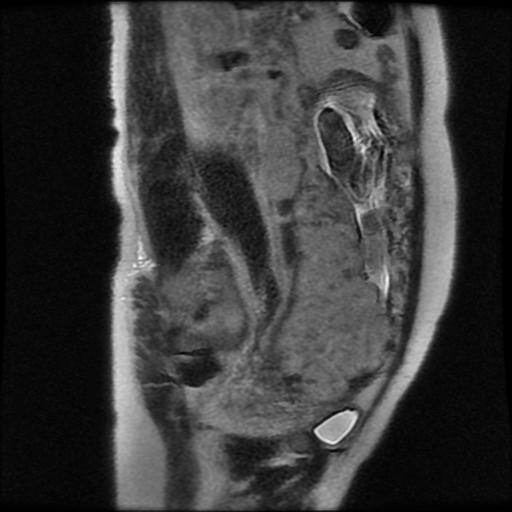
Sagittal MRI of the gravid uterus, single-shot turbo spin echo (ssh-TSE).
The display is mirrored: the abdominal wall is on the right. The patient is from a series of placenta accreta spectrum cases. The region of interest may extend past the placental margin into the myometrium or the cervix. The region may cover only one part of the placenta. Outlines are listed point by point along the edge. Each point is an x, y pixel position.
Region of interest for placenta accreta: outline (308, 165) (294, 214) (297, 272) (268, 353) (291, 404) (330, 408) (347, 403) (381, 369) (390, 346) (350, 202).
The region spans about 45% of the picture's height. It takes up about 7% of the picture's area.